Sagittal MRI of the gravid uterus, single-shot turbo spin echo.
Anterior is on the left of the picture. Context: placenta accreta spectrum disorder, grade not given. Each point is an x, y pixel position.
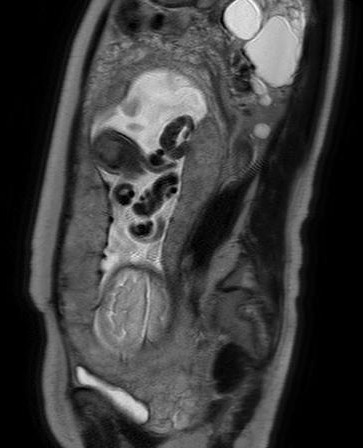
Position of the paraspinal muscle: (303, 105) and (277, 170).
Position of the fetal limb: (108, 144).
Position of the iliopsoas muscle: (226, 207).
Position of the placenta: (181, 228).
Position of the myometrium: (182, 306).